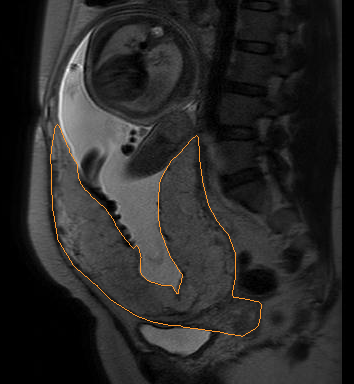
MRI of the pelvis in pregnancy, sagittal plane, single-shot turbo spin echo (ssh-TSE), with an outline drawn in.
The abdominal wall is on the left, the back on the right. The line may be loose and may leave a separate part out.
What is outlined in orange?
The placenta accreta region of interest. From top to bottom the region covers roughly 55% of the picture.